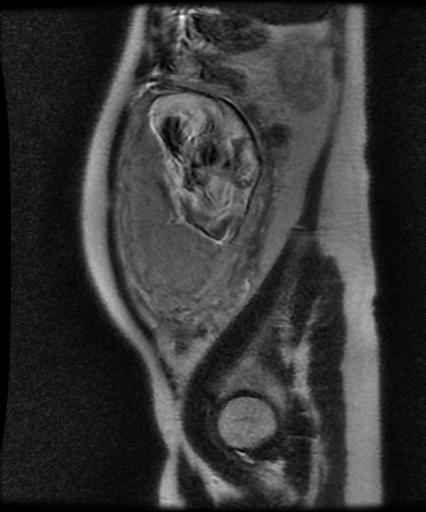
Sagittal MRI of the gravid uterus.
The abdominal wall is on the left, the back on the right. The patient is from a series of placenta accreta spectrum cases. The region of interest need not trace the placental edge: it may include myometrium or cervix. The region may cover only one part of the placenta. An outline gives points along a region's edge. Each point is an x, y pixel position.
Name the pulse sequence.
Single-shot turbo spin echo (ssh-TSE).
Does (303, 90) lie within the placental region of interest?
No, it is outside.
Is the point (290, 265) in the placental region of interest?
No, it is outside.
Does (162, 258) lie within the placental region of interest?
Yes.
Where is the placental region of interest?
Placental region of interest: outline 145,118 157,149 158,178 170,226 220,250 247,215 257,211 227,297 211,318 184,319 159,310 139,292 128,266 121,229 121,164 128,142.